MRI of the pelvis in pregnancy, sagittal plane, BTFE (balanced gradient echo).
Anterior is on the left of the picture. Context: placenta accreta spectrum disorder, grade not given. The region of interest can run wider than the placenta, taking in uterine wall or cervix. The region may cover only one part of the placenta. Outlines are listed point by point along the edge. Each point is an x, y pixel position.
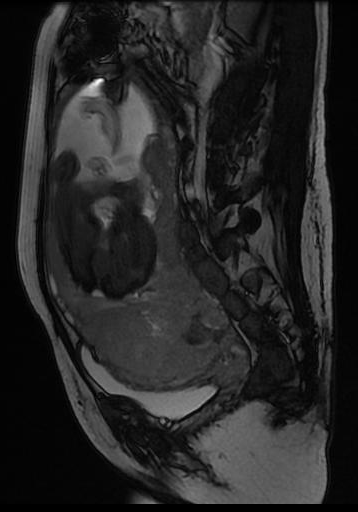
The placental region of interest spans about 55% of the picture's height.
Placental region of interest: outline (168, 121) (178, 154) (176, 239) (182, 257) (248, 350) (239, 381) (225, 389) (123, 386) (70, 325) (48, 278) (47, 218) (80, 290) (129, 300) (150, 283) (162, 252) (156, 181) (144, 169) (144, 154) (147, 139).